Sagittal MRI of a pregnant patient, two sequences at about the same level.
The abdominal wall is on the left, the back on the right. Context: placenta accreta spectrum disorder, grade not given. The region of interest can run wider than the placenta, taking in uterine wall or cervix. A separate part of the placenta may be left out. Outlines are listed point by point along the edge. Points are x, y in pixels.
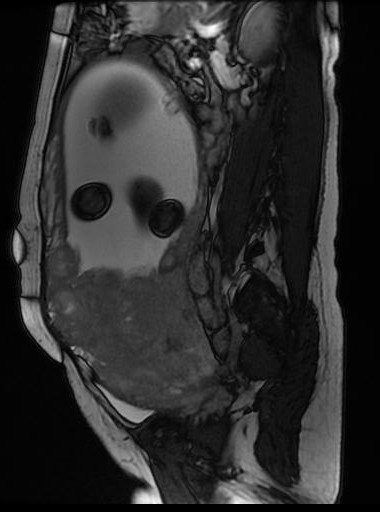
Image 1, balanced steady-state free precession: placenta accreta region of interest, outline 204,189 200,221 186,254 185,287 211,356 212,371 166,400 145,403 120,398 53,330 46,298 46,259 60,245 71,249 80,278 92,271 117,268 123,281 133,281 141,273 172,268.
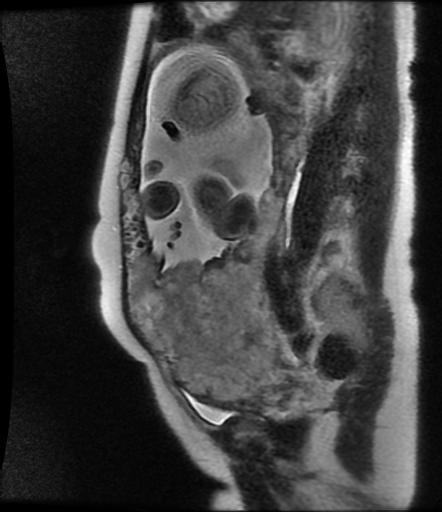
Image 2, single-shot TSE: region of interest, outline 270,188 281,200 265,255 264,292 297,362 289,393 267,408 196,399 126,315 131,253 137,245 153,256 153,280 160,283 183,261 204,273 228,265 251,237.